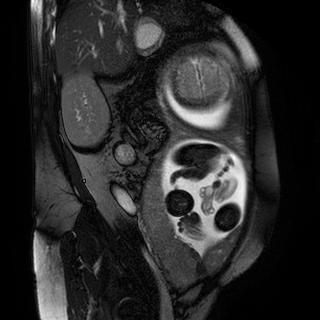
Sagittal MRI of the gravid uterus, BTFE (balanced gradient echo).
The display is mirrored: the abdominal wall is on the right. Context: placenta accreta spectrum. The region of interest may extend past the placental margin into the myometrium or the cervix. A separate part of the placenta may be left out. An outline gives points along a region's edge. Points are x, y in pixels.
Region of interest for placenta accreta: outline (160, 158) (154, 159) (145, 177) (139, 223) (153, 258) (172, 289) (180, 291) (227, 261) (241, 237) (243, 224) (220, 244) (206, 247) (202, 257) (197, 255) (174, 231) (164, 211) (158, 178).
From top to bottom the region covers roughly 40% of the picture.